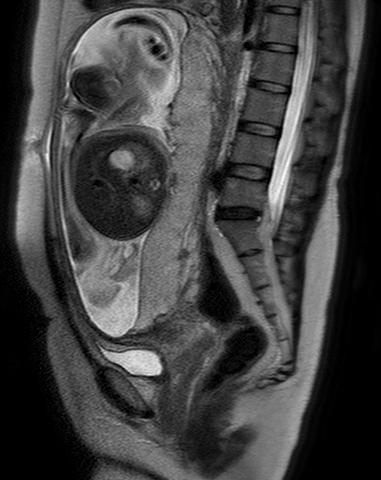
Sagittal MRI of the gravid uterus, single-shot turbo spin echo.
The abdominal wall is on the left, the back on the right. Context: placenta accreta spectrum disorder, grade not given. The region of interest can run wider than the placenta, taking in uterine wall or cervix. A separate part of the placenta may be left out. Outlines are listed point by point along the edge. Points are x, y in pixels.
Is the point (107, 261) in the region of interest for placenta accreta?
No, it lies outside the region.
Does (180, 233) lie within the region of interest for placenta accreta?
Yes, it is inside.
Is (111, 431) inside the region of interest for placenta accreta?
No, it is outside.
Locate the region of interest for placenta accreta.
Region of interest for placenta accreta: outline 187,11 208,28 221,57 226,96 219,141 206,177 202,272 196,306 196,311 215,325 214,341 196,356 169,354 150,344 127,341 139,316 145,244 170,197 172,151 176,145 170,125 180,90 181,60 189,28.